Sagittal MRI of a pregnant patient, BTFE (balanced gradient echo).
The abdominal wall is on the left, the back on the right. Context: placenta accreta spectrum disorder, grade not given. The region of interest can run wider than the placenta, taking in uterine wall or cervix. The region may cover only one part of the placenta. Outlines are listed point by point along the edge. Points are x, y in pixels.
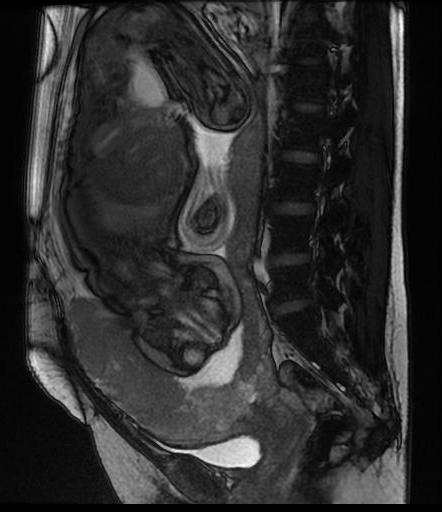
Placental region of interest: outline (266, 87) (265, 204) (254, 280) (264, 302) (275, 390) (298, 402) (313, 421) (300, 449) (282, 456) (260, 454) (251, 436) (181, 449) (162, 442) (96, 383) (76, 353) (72, 303) (89, 299) (103, 308) (153, 369) (192, 392) (229, 379) (242, 356) (242, 307) (228, 259) (235, 203) (227, 155).
The region spans about 70% of the picture's height.